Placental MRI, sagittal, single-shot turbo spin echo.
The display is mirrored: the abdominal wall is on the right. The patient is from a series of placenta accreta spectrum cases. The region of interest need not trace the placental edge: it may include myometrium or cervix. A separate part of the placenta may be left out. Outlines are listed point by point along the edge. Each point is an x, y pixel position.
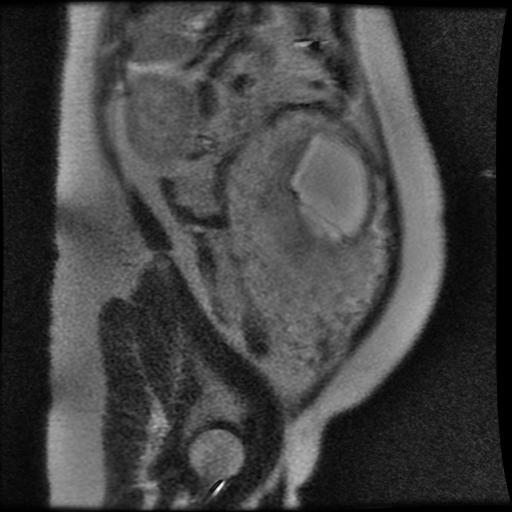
The placenta accreta region of interest spans about 50% of the picture's height.
Placenta accreta region of interest: outline 293,108 274,112 247,135 225,169 224,186 245,283 274,348 298,359 326,354 355,331 391,262 391,244 387,196 373,160 366,227 347,237 316,235 292,172 315,141 342,134 322,113.